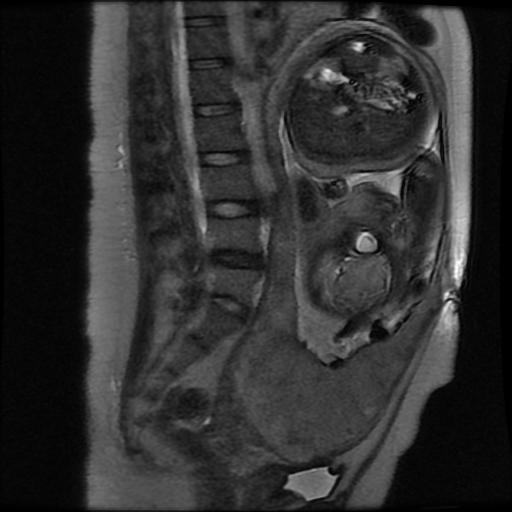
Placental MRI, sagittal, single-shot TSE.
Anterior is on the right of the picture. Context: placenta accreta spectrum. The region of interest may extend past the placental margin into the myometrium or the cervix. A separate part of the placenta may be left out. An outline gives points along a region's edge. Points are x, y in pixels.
The region of interest for placenta accreta takes up about 10% of the picture's area.
Region of interest for placenta accreta: outline 286,186 271,217 261,299 226,362 206,427 218,465 238,479 265,464 311,463 356,444 381,416 440,306 435,275 425,297 387,339 360,349 341,368 320,365 297,343.